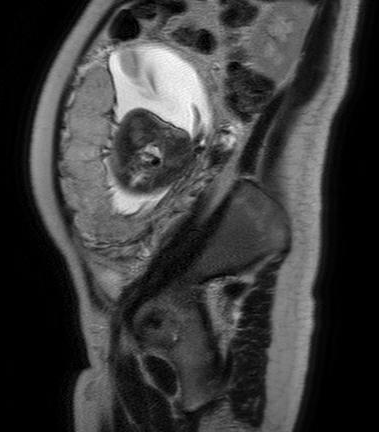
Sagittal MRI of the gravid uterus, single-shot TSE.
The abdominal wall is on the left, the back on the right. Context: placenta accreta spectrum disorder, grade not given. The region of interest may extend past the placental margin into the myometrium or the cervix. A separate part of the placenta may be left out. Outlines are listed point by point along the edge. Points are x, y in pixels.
- The region of interest for placenta accreta spans about 45% of the picture's height.
Region of interest for placenta accreta: outline 107,62 112,101 106,113 108,137 98,158 103,166 108,207 113,214 148,215 144,247 127,255 97,252 82,239 68,211 59,173 68,92 88,71 102,68.